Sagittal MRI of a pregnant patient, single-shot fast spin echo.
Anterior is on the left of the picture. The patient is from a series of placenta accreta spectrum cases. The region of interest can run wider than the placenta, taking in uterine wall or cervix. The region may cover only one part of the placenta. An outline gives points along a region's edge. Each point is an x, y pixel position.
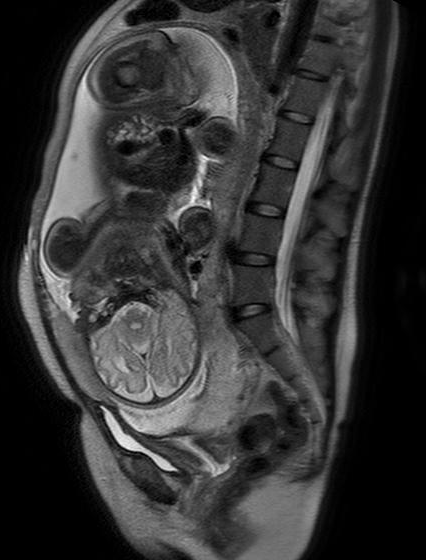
Position of the region of interest for placenta accreta: outline (61, 312) (85, 342) (101, 388) (117, 407) (89, 395) (69, 366) (54, 333).
The region takes up about 1% of the picture's area. At its thickest the region measures about 25% of its long extent.